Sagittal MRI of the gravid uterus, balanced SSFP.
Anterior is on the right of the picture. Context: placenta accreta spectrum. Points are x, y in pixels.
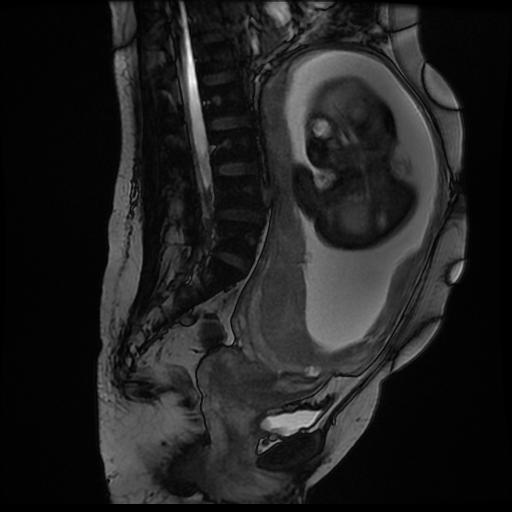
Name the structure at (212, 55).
Maternal vertebral body.
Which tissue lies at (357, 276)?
Amniotic fluid.
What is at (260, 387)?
Cervix.
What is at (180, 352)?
Rectum or sigmoid colon.
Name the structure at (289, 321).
Placenta.